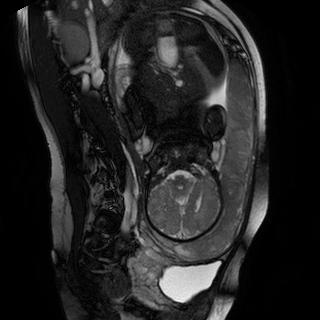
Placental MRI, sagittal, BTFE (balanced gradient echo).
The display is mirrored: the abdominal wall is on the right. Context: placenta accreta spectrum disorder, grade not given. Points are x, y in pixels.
Fetal trunk: (194, 89), (148, 111) and (180, 130).
Iliopsoas muscle: (110, 151).
Myometrium: (187, 253).
Maternal bladder: (178, 283).
Cervix: (146, 290).